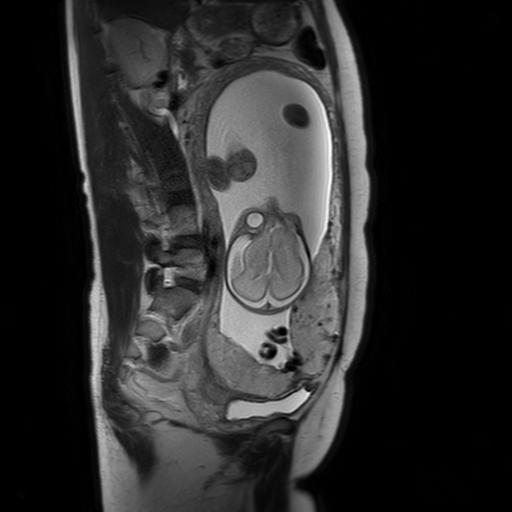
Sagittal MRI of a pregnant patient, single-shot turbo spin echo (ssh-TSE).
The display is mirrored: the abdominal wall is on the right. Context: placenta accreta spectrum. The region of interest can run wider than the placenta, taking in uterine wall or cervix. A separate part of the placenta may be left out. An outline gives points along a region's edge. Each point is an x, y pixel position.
- The region of interest for placenta accreta fills about 4% of the picture.
- From top to bottom the region covers roughly 40% of the picture.
Region of interest for placenta accreta: outline (330, 224) (317, 252) (312, 282) (296, 301) (290, 323) (296, 368) (285, 371) (264, 366) (218, 331) (220, 277) (182, 382) (195, 412) (208, 427) (222, 414) (229, 398) (275, 397) (325, 367) (341, 318).